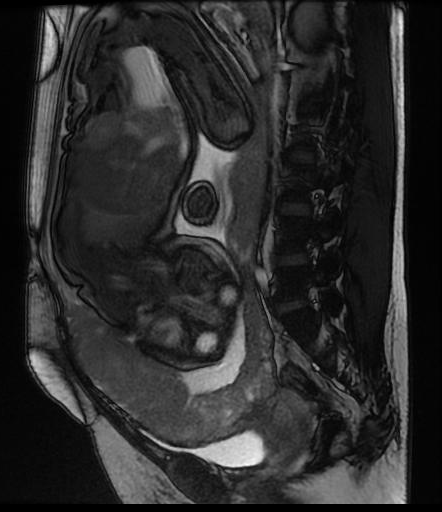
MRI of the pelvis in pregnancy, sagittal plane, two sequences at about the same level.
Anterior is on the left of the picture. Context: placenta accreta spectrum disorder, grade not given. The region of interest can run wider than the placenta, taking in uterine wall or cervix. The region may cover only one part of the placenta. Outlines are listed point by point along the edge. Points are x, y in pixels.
Image 1, BTFE (balanced gradient echo): region of interest for placenta accreta, outline 271,80 271,158 268,207 260,241 260,303 280,379 308,402 306,443 288,456 250,430 200,445 168,443 130,418 99,389 71,339 64,303 82,307 146,356 172,370 194,394 210,392 236,378 246,350 244,293 224,238 231,222 234,168.
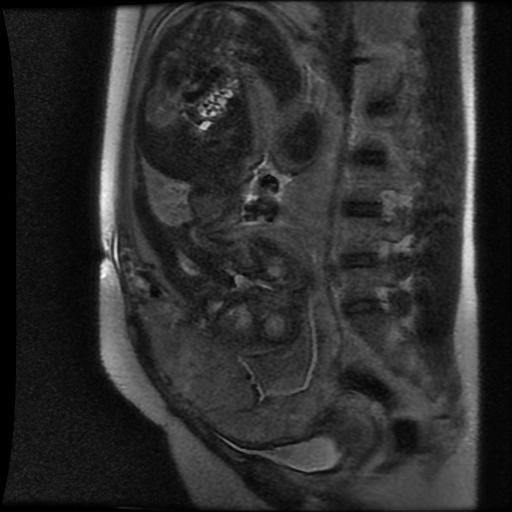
Image 2, single-shot fast spin echo: region of interest, outline 327,113 339,114 344,126 330,182 326,245 327,288 337,317 336,374 382,432 376,449 359,452 323,431 248,449 196,413 157,368 141,327 145,300 173,304 233,351 260,397 306,387 316,341 309,260 283,204 288,188 314,170.